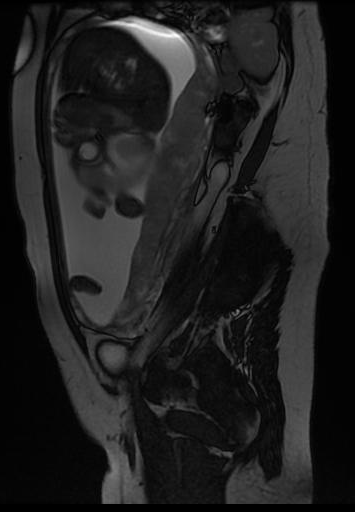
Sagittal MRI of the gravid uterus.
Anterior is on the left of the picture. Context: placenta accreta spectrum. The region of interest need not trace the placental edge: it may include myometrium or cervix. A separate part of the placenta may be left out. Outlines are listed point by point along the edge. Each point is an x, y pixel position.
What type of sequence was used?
Balanced steady-state free precession.
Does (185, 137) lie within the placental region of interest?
Yes, it lies within the region.
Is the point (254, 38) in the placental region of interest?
No.
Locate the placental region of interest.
Placental region of interest: outline 205,74 218,83 218,94 205,108 204,115 211,115 210,142 176,257 147,328 139,336 113,335 103,330 126,293 163,135 175,116 180,94 189,81.